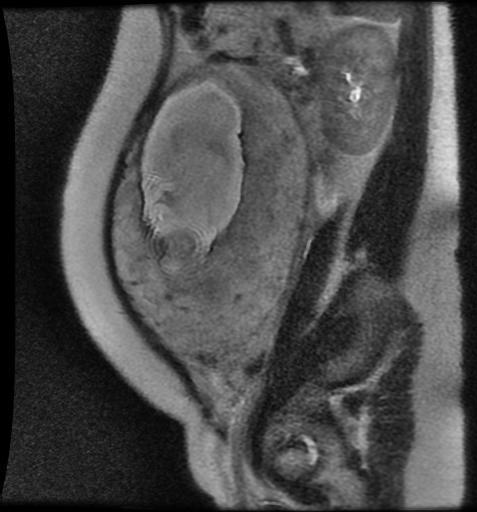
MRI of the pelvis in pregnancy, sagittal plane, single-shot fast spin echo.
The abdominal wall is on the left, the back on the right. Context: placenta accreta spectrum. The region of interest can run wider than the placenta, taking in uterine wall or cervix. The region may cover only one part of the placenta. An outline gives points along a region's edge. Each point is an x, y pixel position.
The placenta accreta region of interest fills about 12% of the picture. It spans about 60% of the picture's height.
Position of the placenta accreta region of interest: outline (216, 67) (266, 79) (294, 112) (312, 163) (290, 297) (265, 337) (224, 368) (178, 352) (129, 299) (114, 262) (111, 227) (120, 173) (137, 139) (143, 224) (163, 270) (198, 266) (220, 245) (242, 182) (236, 99) (214, 82) (176, 88) (198, 69).